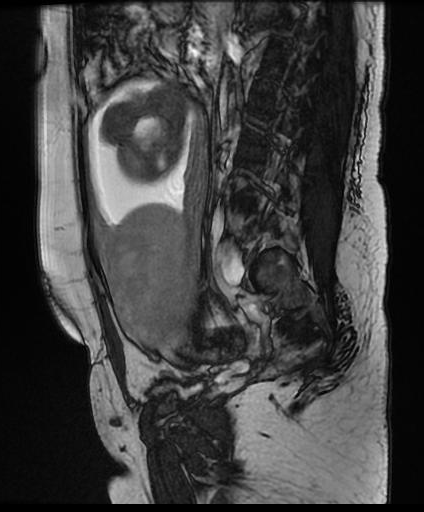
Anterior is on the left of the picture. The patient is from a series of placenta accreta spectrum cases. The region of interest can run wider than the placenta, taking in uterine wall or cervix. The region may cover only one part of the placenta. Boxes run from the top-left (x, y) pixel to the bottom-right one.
Sagittal MRI of the gravid uterus, balanced steady-state free precession.
- The placenta accreta region of interest spans about 30% of the picture's height.
Placenta accreta region of interest: box (93, 205) to (200, 353).